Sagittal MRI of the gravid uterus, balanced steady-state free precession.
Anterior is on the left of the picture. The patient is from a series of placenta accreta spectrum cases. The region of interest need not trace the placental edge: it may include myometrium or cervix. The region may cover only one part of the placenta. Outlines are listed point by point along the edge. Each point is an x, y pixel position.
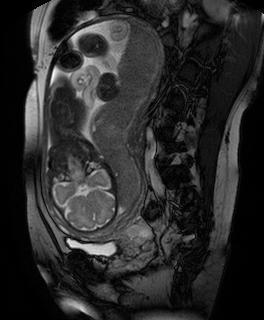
Region of interest for placenta accreta: outline 133,16 147,22 159,35 164,59 144,132 143,207 137,217 125,220 115,174 92,140 91,119 99,107 112,102 120,92 119,63 130,40.
The region spans about 65% of the picture's height. It fills about 9% of the picture.